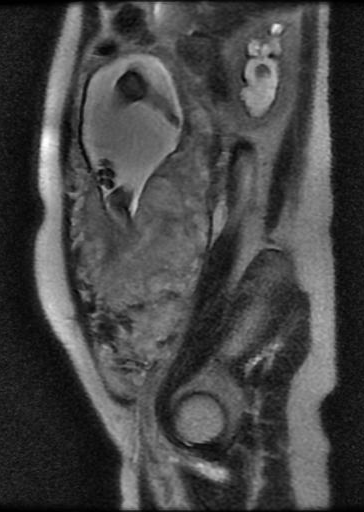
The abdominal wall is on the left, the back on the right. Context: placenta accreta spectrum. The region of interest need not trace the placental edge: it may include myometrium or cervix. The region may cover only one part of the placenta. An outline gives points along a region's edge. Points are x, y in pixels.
Sagittal MRI of the gravid uterus, single-shot turbo spin echo.
The region of interest for placenta accreta fills about 13% of the picture. It spans about 65% of the picture's height.
Region of interest for placenta accreta: outline 183,77 221,136 210,230 171,349 128,404 108,388 82,300 73,141 103,203 128,232 158,166 187,133.